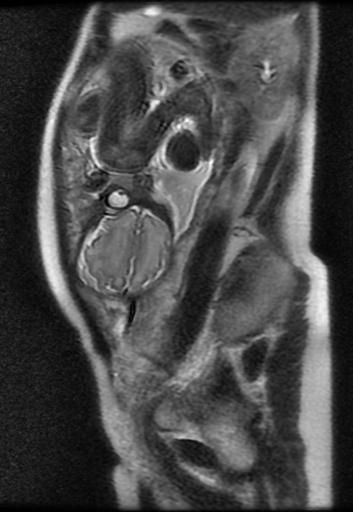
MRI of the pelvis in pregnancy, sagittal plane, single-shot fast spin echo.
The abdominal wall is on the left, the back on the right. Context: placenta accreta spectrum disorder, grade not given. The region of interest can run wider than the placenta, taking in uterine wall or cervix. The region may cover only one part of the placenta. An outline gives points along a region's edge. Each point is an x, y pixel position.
Placenta accreta region of interest: outline 193,232 173,299 148,357 120,361 119,347 129,335 139,295 166,269 179,242.
The region spans about 25% of the picture's height.